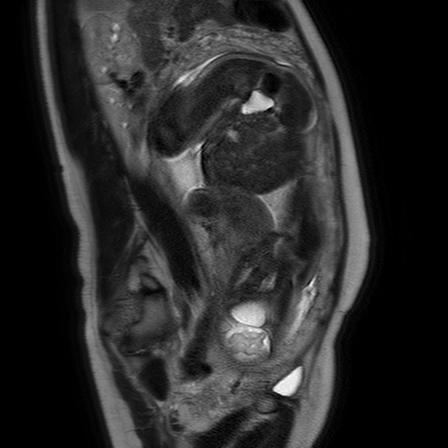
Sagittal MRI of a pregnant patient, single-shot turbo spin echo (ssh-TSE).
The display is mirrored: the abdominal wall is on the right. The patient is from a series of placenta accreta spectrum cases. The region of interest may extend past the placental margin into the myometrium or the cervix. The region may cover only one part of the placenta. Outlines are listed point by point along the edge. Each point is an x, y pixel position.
Region of interest for placenta accreta: outline (330, 135) (323, 135) (320, 144) (319, 169) (325, 194) (328, 236) (325, 258) (315, 293) (297, 335) (278, 364) (260, 370) (237, 369) (244, 374) (262, 374) (289, 362) (314, 334) (336, 290) (340, 243) (335, 198) (335, 162).
Measurements: From top to bottom the region covers roughly 55% of the picture.